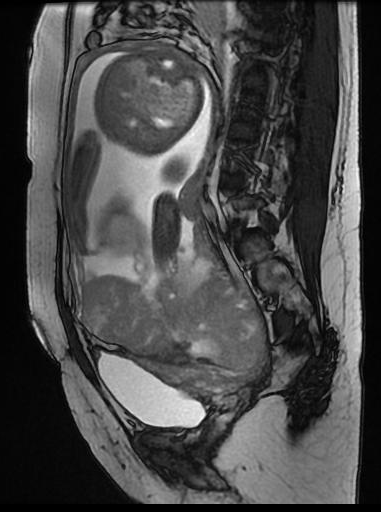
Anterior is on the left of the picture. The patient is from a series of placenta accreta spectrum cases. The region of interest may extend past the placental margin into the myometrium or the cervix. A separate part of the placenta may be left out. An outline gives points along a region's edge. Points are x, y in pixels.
Sagittal MRI of a pregnant patient.
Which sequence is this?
Balanced steady-state free precession.
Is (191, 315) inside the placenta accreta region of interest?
Yes.
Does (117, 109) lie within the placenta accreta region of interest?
No, it lies outside the region.
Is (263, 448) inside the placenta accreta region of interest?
No, it is outside.
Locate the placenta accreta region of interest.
Placenta accreta region of interest: outline (202, 173) (221, 236) (259, 306) (269, 343) (269, 376) (259, 387) (207, 403) (186, 398) (94, 335) (75, 308) (75, 289) (91, 278) (110, 274) (155, 289) (178, 272) (197, 237) (179, 191).